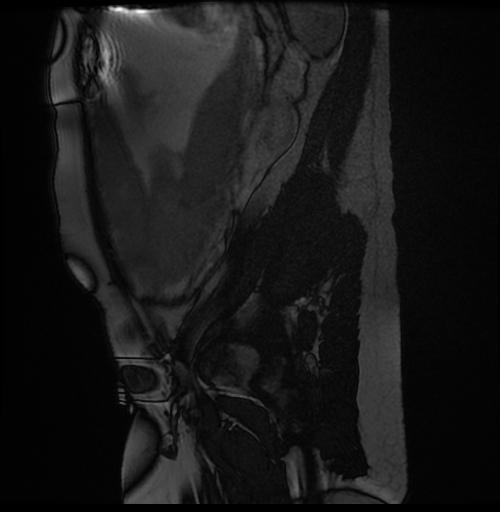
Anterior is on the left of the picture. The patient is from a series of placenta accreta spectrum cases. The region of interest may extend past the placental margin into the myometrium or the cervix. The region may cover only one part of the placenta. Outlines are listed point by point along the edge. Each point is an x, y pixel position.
Sagittal MRI of the gravid uterus, balanced turbo field echo.
{"placental region of interest": "outline (246, 23) (261, 37) (262, 93) (227, 242) (194, 296) (150, 301) (131, 285) (108, 230) (92, 151) (99, 103) (149, 193) (156, 179) (179, 175) (193, 117) (235, 55)"}
The region takes up about 9% of the picture's area.